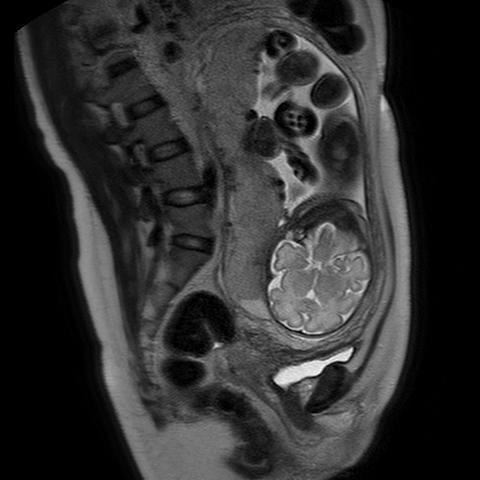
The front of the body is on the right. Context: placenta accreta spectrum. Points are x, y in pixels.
Sagittal MRI of the gravid uterus, single-shot TSE.
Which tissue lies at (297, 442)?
Pubic bone.
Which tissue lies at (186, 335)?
Rectum or sigmoid colon.
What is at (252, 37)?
Placenta.
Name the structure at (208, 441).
Subcutaneous fat.
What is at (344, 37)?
Maternal bowel.